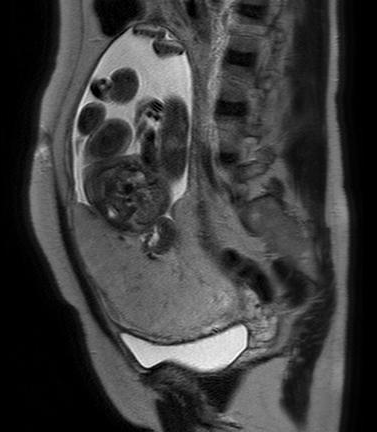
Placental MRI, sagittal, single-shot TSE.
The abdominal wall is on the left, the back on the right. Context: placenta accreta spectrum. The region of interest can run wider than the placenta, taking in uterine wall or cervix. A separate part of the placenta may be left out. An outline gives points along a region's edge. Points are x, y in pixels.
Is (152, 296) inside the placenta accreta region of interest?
Yes.
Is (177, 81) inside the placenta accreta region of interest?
No, it is outside.
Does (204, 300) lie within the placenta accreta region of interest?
Yes, it lies within the region.
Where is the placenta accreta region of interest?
Placenta accreta region of interest: outline (191, 195) (202, 195) (206, 248) (239, 292) (236, 316) (193, 338) (161, 344) (123, 329) (103, 309) (76, 250) (70, 216) (75, 203) (88, 208) (110, 230) (133, 238) (148, 258) (157, 259) (178, 236) (173, 209).